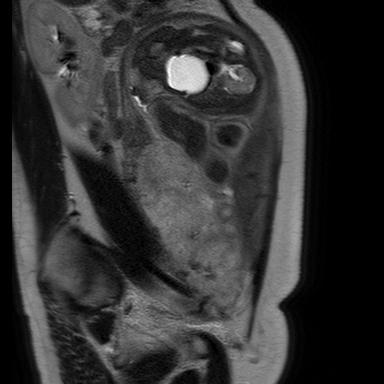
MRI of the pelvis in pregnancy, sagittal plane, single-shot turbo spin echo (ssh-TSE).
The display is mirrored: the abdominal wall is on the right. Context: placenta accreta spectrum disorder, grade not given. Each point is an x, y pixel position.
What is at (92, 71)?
Maternal kidney.
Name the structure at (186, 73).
Fetal trunk.
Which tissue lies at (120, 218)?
Iliopsoas muscle.
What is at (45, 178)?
Paraspinal muscle.
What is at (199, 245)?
Placenta.